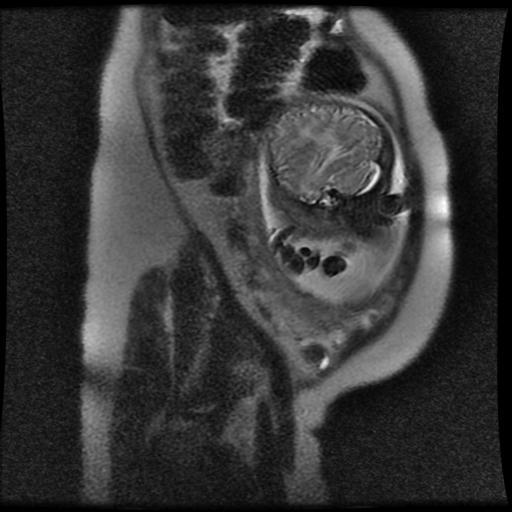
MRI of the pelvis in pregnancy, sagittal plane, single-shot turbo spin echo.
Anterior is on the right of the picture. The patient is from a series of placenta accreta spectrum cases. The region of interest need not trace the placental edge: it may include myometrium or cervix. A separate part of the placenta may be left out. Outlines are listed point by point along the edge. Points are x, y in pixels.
Placenta accreta region of interest: outline (255, 144) (251, 145) (236, 201) (231, 234) (255, 289) (296, 349) (331, 349) (390, 301) (396, 263) (379, 288) (356, 302) (332, 303) (305, 296) (285, 276) (269, 246) (261, 215).
- From top to bottom the region covers roughly 40% of the picture.
- It fills about 3% of the picture.